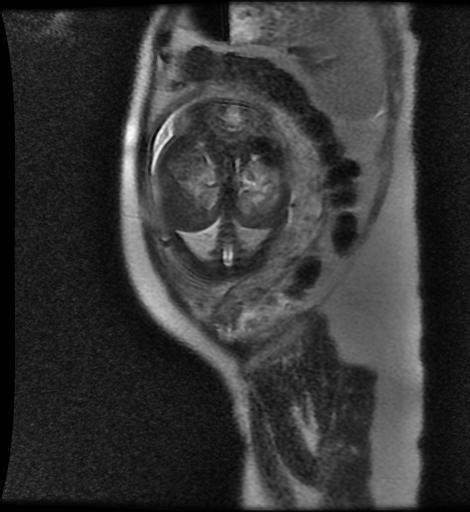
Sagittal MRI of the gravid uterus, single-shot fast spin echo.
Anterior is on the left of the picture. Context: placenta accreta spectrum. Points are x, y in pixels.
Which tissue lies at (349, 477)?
Gluteal muscle.
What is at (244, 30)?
Maternal liver.